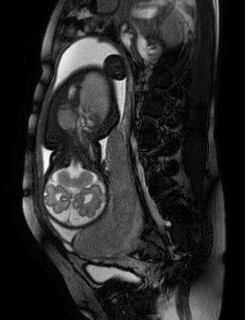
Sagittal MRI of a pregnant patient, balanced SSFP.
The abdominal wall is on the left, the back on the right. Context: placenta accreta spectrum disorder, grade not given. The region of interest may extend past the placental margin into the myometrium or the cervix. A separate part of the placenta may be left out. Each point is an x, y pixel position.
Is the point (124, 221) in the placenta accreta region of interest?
Yes, it is inside.
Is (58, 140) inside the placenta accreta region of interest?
No, it is outside.
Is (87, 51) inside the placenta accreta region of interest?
No, it is outside.